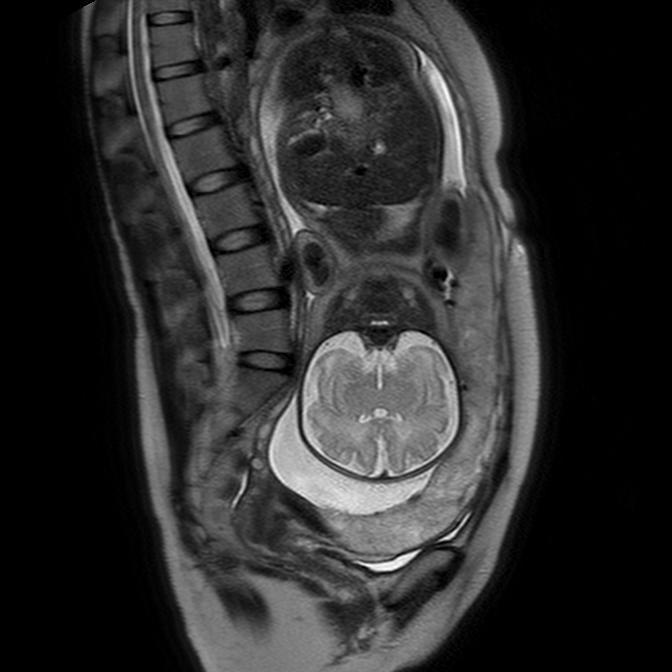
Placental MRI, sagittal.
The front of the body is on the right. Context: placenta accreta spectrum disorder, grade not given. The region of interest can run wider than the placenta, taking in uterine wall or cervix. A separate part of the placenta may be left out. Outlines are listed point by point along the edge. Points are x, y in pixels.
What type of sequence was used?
Single-shot turbo spin echo (ssh-TSE).
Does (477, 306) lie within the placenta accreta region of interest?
Yes, it lies within the region.
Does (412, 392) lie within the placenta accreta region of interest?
No.
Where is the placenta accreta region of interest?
Placenta accreta region of interest: outline 477,182 470,251 455,295 464,407 458,442 432,478 404,503 381,513 304,503 272,481 261,464 251,468 240,519 244,530 267,547 287,536 306,536 358,556 391,558 442,536 477,502 502,420 508,360 502,238 491,202.